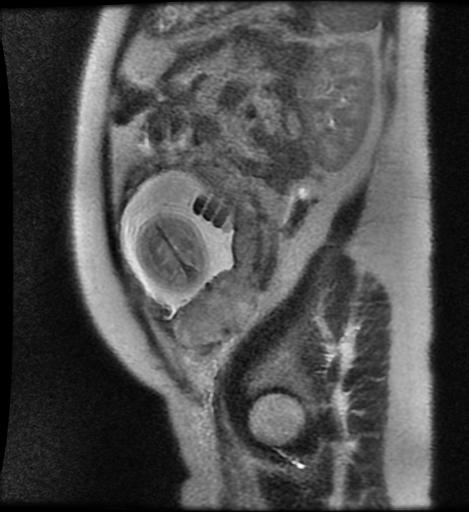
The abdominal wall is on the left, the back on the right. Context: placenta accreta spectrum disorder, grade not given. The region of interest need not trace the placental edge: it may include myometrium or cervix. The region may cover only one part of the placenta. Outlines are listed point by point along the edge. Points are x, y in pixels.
Sagittal MRI of a pregnant patient, single-shot fast spin echo.
Placenta accreta region of interest: outline 228,270 245,270 253,287 247,317 223,341 196,346 177,344 164,328 150,300 172,321.
At its thickest the region measures about 50% of its long extent. It takes up about 2% of the picture's area.